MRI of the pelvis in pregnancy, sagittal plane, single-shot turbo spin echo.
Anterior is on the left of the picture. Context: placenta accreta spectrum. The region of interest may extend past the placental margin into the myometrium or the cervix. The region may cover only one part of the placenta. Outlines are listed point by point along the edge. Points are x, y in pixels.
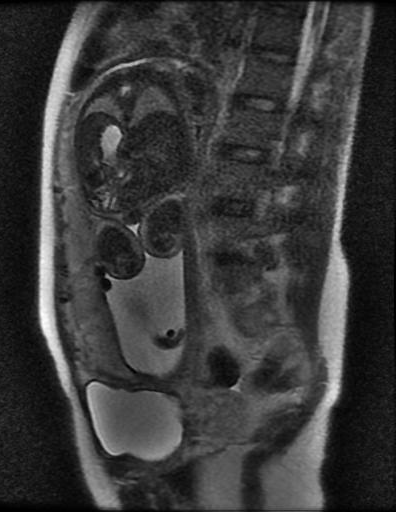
The placenta accreta region of interest fills about 5% of the picture.
{"placenta accreta region of interest": "outline (77, 94) (74, 159) (117, 350) (133, 370) (172, 381) (172, 391) (97, 375) (67, 348) (60, 331) (55, 267) (58, 136) (64, 111)"}